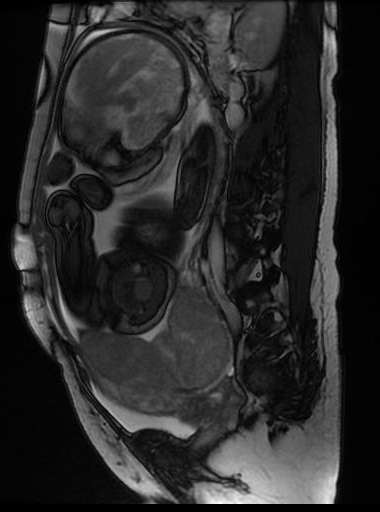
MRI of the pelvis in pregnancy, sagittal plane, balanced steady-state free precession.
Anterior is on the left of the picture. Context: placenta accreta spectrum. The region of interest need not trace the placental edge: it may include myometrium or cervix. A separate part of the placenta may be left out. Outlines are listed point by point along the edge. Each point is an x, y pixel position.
The placenta accreta region of interest spans about 40% of the picture's height.
Placenta accreta region of interest: outline 206,235 200,254 206,282 229,330 234,374 247,401 237,420 222,427 116,401 93,379 79,338 79,331 114,335 149,347 165,338 188,258.